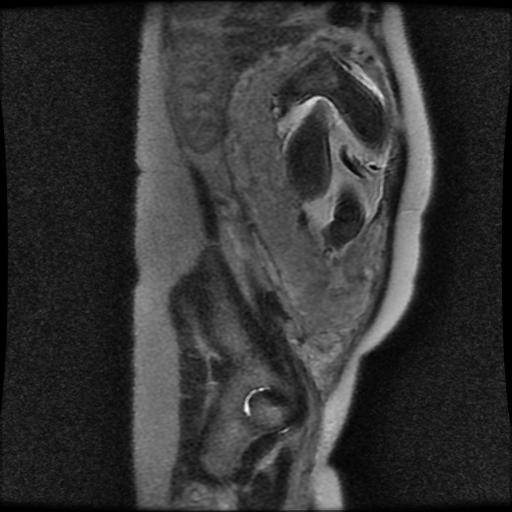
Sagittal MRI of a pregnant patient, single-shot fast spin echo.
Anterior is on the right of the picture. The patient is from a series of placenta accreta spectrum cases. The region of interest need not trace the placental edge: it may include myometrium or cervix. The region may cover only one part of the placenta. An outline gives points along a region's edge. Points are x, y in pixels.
- The region of interest for placenta accreta spans about 60% of the picture's height.
- It takes up about 7% of the picture's area.
Position of the region of interest for placenta accreta: outline 295,45 248,61 231,91 222,133 238,195 283,290 292,338 324,355 354,335 378,295 387,200 366,236 340,260 329,257 306,226 284,180 273,118 273,92 307,50.